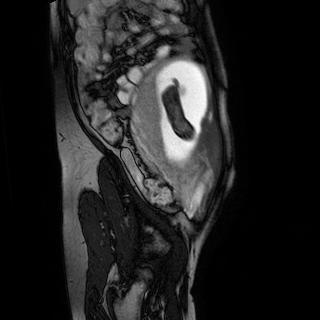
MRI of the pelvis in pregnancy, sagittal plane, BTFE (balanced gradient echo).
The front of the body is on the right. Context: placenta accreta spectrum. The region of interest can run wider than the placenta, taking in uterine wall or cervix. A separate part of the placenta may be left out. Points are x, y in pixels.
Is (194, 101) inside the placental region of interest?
No, it is outside.
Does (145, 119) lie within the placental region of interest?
Yes, it lies within the region.
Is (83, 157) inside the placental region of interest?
No, it is outside.